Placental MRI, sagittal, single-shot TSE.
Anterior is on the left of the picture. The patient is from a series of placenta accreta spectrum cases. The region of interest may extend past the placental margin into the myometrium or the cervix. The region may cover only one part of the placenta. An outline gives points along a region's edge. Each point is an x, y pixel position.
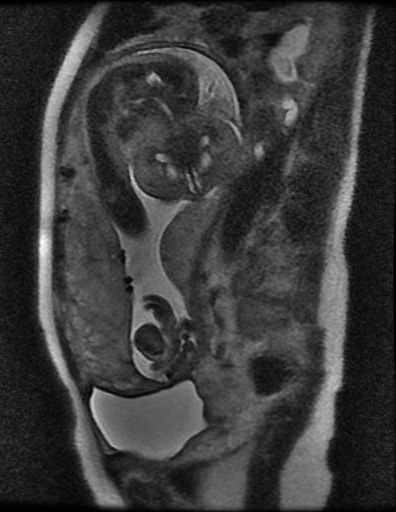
Region of interest for placenta accreta: outline (73, 106) (92, 174) (118, 237) (130, 292) (126, 325) (129, 350) (139, 374) (168, 384) (159, 390) (110, 392) (76, 370) (63, 331) (58, 294) (60, 160) (62, 129).
The region takes up about 7% of the picture's area. It spans about 55% of the picture's height.